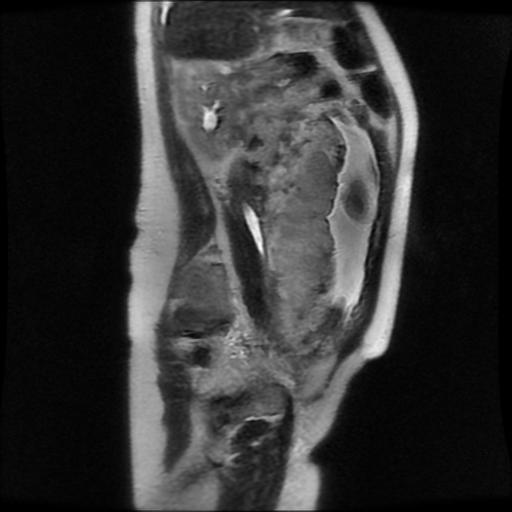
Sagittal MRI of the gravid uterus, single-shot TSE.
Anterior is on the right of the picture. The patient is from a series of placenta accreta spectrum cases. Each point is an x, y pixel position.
Position of the maternal bowel: (351, 49), (304, 66) and (375, 93).
Position of the placenta: (303, 216) and (323, 273).
Position of the gluteal muscle: (178, 395).